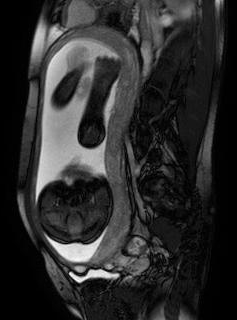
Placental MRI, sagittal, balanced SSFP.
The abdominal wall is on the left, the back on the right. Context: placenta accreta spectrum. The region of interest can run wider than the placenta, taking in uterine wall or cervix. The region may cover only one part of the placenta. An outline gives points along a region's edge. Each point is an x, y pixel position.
Placental region of interest: outline 79,25 107,26 126,37 139,56 139,87 125,138 132,226 127,241 100,266 89,262 99,250 115,209 114,187 107,170 106,151 111,114 123,71 122,56 102,41 77,36 66,41 46,60 55,41.
Measurements: The region spans about 75% of the picture's height.